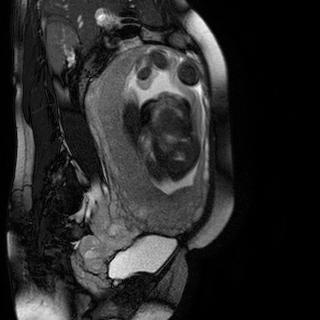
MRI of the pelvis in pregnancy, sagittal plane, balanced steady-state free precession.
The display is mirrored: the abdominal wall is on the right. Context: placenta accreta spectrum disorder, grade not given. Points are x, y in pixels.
Maternal bowel: (149, 18) and (179, 39).
Fetal limb: (189, 75).
Iliopsoas muscle: (71, 82).
Fetal trunk: (170, 123).
Placenta: (198, 199).
Maternal bladder: (148, 256).
Pubic bone: (135, 291).